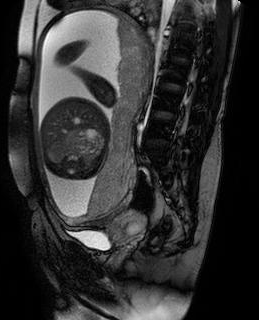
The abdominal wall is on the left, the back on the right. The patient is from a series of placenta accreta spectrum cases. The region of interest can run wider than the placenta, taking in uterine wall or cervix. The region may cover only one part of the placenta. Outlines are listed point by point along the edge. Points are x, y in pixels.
MRI of the pelvis in pregnancy, sagittal plane, balanced steady-state free precession.
Placenta accreta region of interest: outline (122, 12) (138, 24) (151, 43) (153, 69) (144, 107) (136, 120) (135, 174) (125, 205) (146, 217) (145, 227) (116, 239) (108, 230) (82, 224) (112, 150) (114, 113) (122, 95).
- At its thickest the region measures about 15% of its long extent.